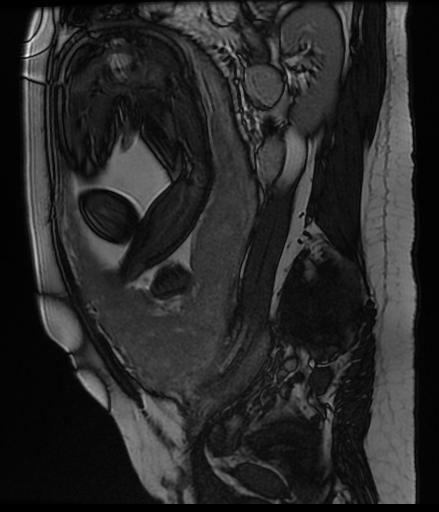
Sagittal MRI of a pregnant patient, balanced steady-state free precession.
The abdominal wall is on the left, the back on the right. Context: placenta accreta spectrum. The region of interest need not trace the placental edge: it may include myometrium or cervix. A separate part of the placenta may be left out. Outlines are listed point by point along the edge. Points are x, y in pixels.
From top to bottom the placenta accreta region of interest covers roughly 55% of the picture. It takes up about 9% of the picture's area.
{"placenta accreta region of interest": "outline (218, 107) (234, 117) (259, 198) (243, 253) (226, 358) (205, 393) (174, 401) (153, 395) (144, 387) (119, 363) (98, 331) (66, 252) (60, 202) (72, 177) (77, 230) (91, 265) (111, 285) (138, 291) (150, 314) (168, 315) (196, 284) (191, 239) (220, 183) (211, 120) (212, 109)"}